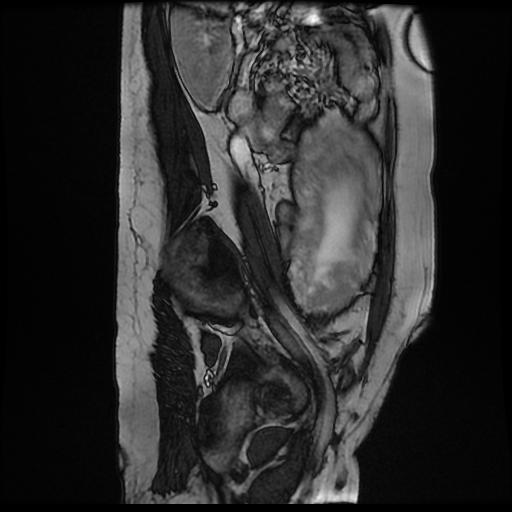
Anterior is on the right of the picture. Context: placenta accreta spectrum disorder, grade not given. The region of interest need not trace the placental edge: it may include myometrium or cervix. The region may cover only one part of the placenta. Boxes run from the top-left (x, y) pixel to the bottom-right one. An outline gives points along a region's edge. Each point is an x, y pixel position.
Sagittal MRI of the gravid uterus, BTFE (balanced gradient echo), slices from one side toward the other.
Image 1: placental region of interest, box (290, 262) to (363, 315).
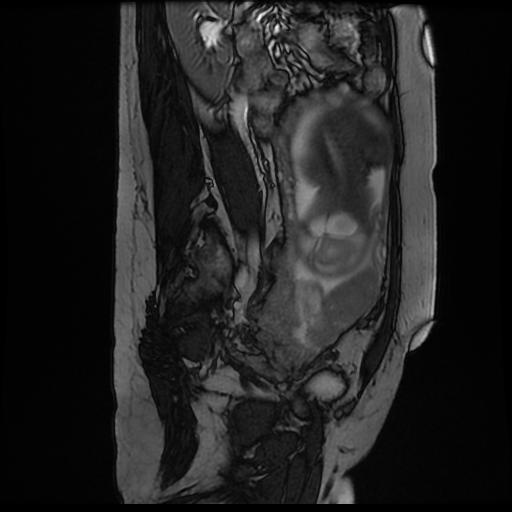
Image 2: region of interest, outline 278,155 285,242 254,336 267,362 291,379 365,316 380,289 381,274 373,265 364,268 335,287 324,301 322,286 312,280 295,280 291,182 287,165.
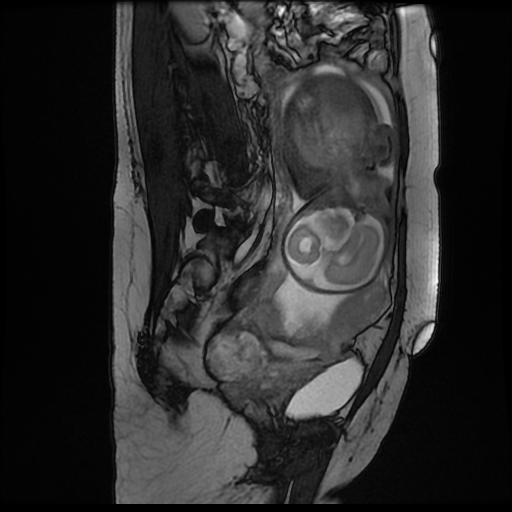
Image 3: region of interest, outline 279,180 268,258 260,277 242,308 217,328 206,346 209,373 218,379 218,389 237,410 251,417 282,413 311,379 350,355 353,337 379,316 392,295 387,259 374,282 355,293 320,331 291,336 284,330 281,304 272,299 285,276 277,246 291,209 291,196.
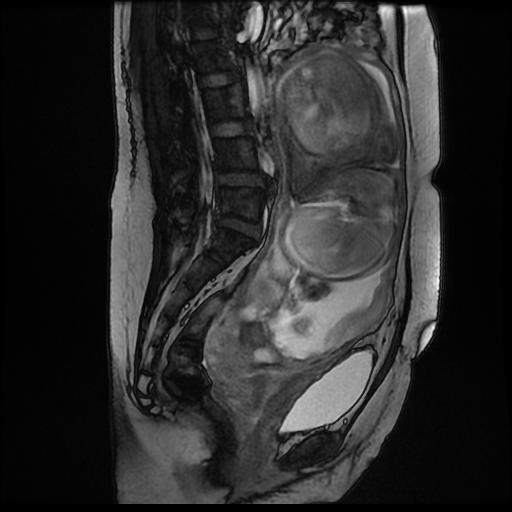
Image 4: region of interest, outline 278,189 266,239 210,327 204,346 208,375 224,404 252,417 266,417 280,408 293,392 323,374 355,342 378,328 386,318 395,282 392,268 371,302 344,317 329,333 322,352 305,359 279,354 261,322 277,304 288,281 288,268 278,250 278,226 287,201 285,192.
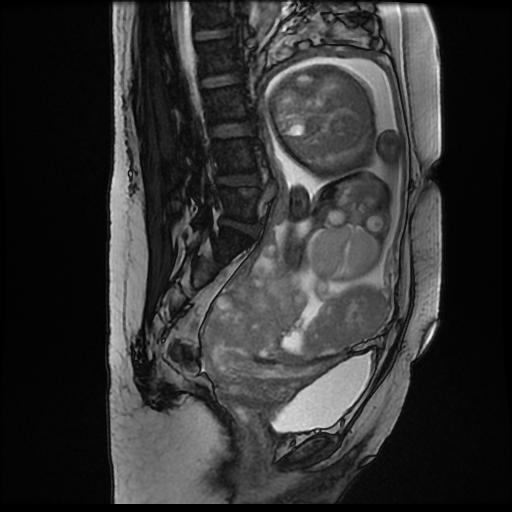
Image 5: region of interest, outline 275,166 275,201 260,240 217,295 199,337 201,371 219,397 234,414 258,410 270,418 353,346 386,330 394,318 398,277 398,271 385,289 363,285 338,296 311,323 302,349 286,355 277,340 301,313 304,293 280,261 271,234 291,196.
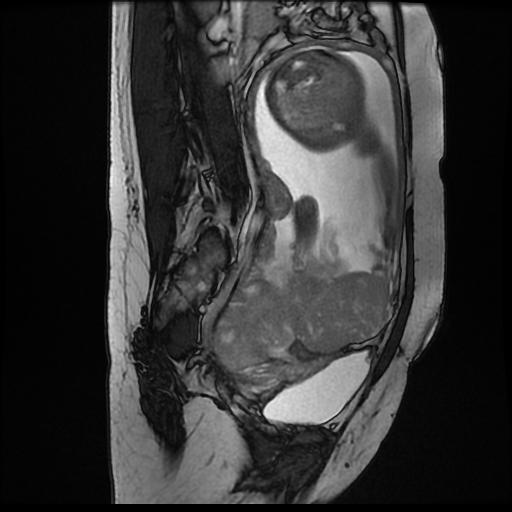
Image 6: region of interest, outline 271,170 260,174 259,227 209,341 240,391 258,396 291,387 343,356 350,342 374,337 389,321 394,301 385,272 332,278 347,265 341,262 312,260 282,283 266,281 271,221 290,203.
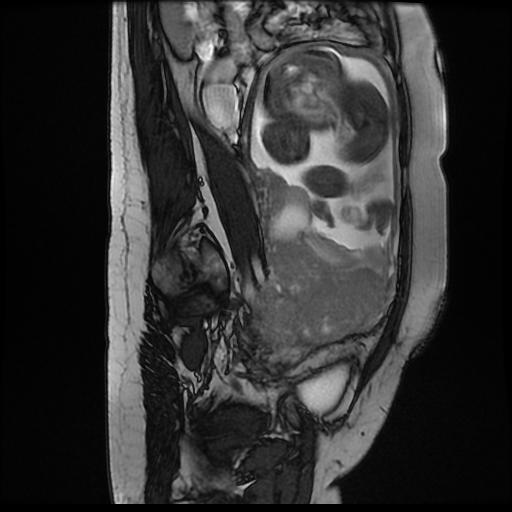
Image 7: region of interest, outline 258,168 249,171 259,197 268,277 251,296 249,314 255,353 279,371 379,324 395,295 397,256 391,237 378,248 337,246 317,237 302,188.
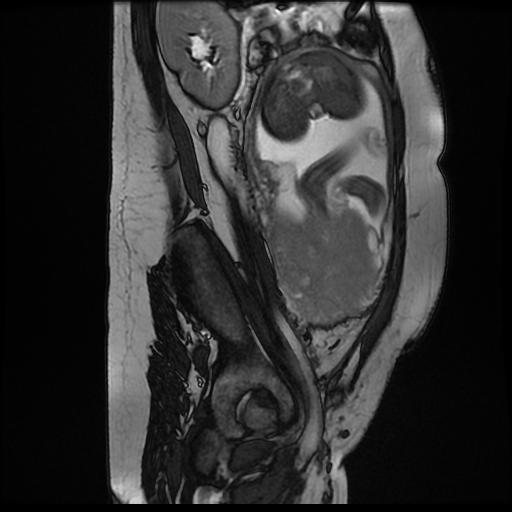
Image 8: region of interest, outline 264,157 245,161 297,322 331,328 375,307 390,262 390,203 380,240 360,217 344,211 337,190 326,216 314,211 296,185 292,162.
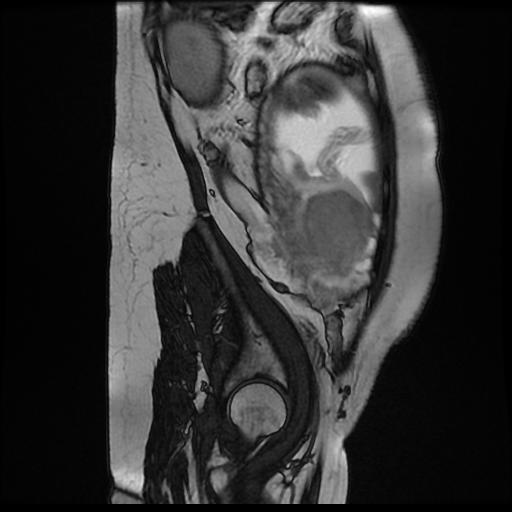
Image 9: region of interest, outline 276,147 262,156 258,182 278,222 296,287 322,311 343,307 366,278 375,211 346,179 312,178.